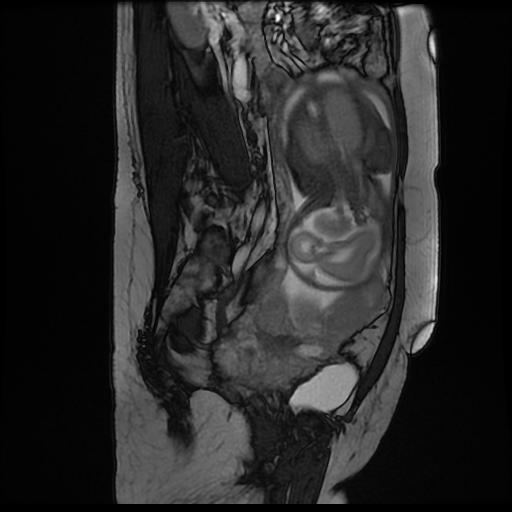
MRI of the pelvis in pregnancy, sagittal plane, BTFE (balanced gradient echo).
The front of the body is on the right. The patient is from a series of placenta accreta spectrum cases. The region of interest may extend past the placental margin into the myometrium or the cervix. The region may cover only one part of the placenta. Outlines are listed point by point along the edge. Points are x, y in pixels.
Measurements: The placental region of interest fills about 5% of the picture. From top to bottom the region covers roughly 40% of the picture.
Position of the placental region of interest: outline 274,174 277,225 268,267 256,297 209,351 214,377 256,391 289,389 315,376 321,366 346,359 341,353 343,342 386,313 391,303 390,254 386,251 368,283 347,292 323,311 312,294 289,295 280,286 287,270 284,241 292,206.